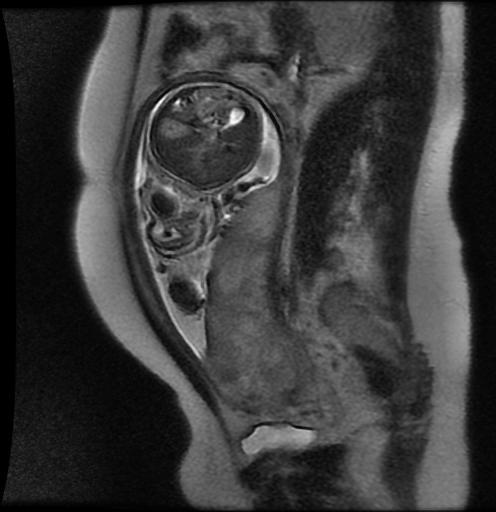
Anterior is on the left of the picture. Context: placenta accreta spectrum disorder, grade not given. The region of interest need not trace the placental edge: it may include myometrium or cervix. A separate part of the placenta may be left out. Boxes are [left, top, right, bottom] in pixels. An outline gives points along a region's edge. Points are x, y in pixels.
MRI of the pelvis in pregnancy, sagittal plane, two sequences at about the same level.
Image 1, single-shot TSE: placental region of interest, box [205, 180, 314, 413].
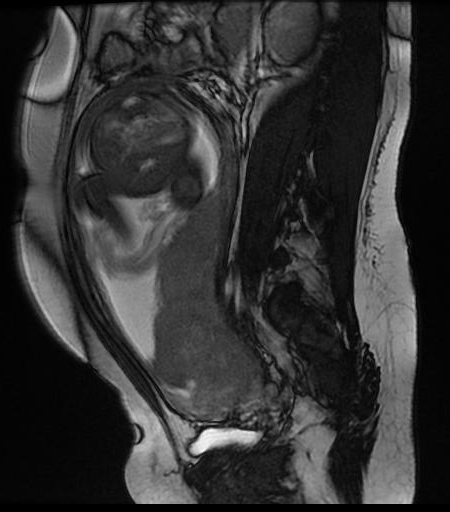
Image 2, balanced SSFP: region of interest, outline 237,177 221,296 227,321 264,372 260,403 242,420 198,421 167,407 151,375 153,319 167,306 160,283 163,255 187,214.